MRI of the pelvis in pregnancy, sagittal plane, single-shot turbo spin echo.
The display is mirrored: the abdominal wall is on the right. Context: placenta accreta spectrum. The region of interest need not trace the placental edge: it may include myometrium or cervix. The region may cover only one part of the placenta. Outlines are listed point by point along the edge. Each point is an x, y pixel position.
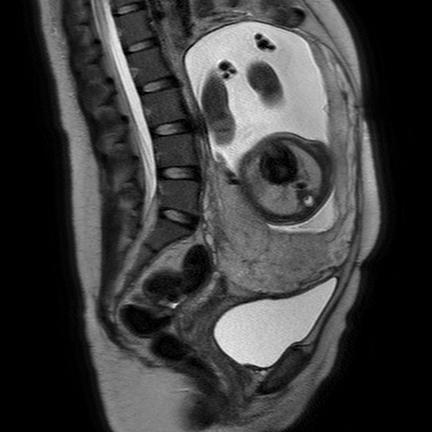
Position of the region of interest for placenta accreta: outline (314, 40) (312, 52) (328, 91) (339, 212) (324, 233) (271, 231) (238, 180) (208, 159) (201, 217) (216, 272) (183, 304) (177, 321) (184, 332) (211, 328) (235, 304) (303, 289) (344, 261) (355, 223) (355, 105) (348, 74).
Measurements: The region spans about 70% of the picture's height. It takes up about 9% of the picture's area.